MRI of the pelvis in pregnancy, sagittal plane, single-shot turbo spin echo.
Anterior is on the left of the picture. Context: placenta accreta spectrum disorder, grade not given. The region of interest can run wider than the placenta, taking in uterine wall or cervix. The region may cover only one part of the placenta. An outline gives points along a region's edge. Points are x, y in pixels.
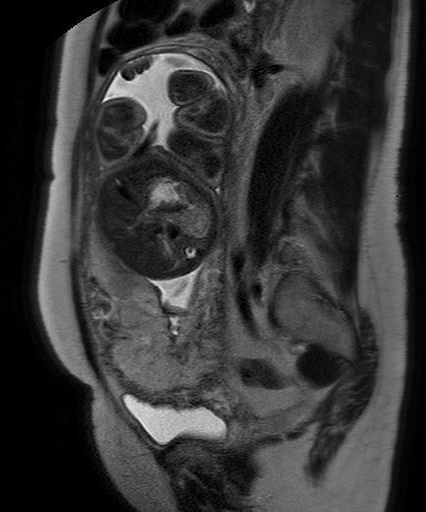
{"placenta accreta region of interest": "outline 91,209 109,255 150,286 171,332 180,325 198,271 223,249 226,284 216,325 222,383 194,408 152,406 109,371 79,285"}
From top to bottom the region covers roughly 40% of the picture. It takes up about 7% of the picture's area.